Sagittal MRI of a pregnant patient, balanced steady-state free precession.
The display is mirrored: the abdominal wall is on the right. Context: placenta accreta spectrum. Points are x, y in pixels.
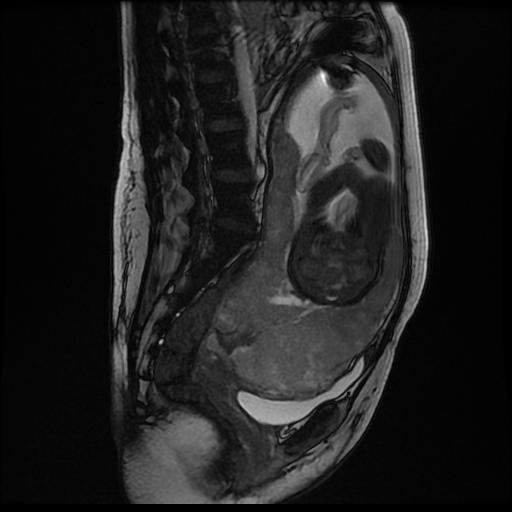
{"maternal bowel": "(340, 37)", "amniotic fluid": "(318, 94)", "subcutaneous fat": "(136, 227) and (152, 472)", "maternal vertebral body": "(227, 241)", "cervix": "(218, 375)", "placenta": "(310, 378)"}